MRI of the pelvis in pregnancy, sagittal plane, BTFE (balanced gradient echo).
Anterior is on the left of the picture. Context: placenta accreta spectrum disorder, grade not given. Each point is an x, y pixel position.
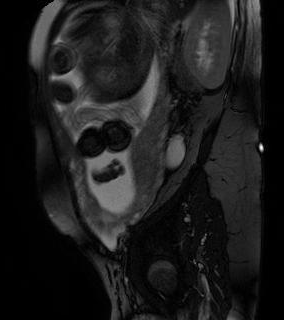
Position of the maternal bowel: (169, 17).
Position of the fetal trunk: (116, 61).
Position of the umbilical cord: (129, 110).
Position of the iliopsoas muscle: (184, 110).
Position of the myometrium: (108, 225).
Position of the hip bone: (157, 238).